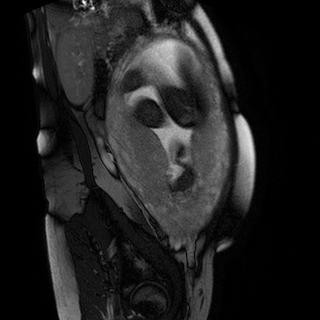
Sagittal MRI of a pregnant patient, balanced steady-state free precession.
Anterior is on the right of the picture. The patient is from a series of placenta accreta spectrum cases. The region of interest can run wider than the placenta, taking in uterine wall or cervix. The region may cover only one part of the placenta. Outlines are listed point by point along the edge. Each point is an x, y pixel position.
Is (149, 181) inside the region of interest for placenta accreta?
Yes, it is inside.
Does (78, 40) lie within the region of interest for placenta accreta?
No, it is outside.
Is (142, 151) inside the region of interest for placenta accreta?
Yes, it is inside.
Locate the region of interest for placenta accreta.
Region of interest for placenta accreta: outline (114, 101) (107, 105) (109, 145) (122, 175) (177, 249) (212, 215) (228, 176) (230, 135) (219, 102) (209, 123) (193, 137) (198, 186) (187, 195) (175, 195) (168, 188) (164, 148) (157, 135) (137, 123) (125, 105).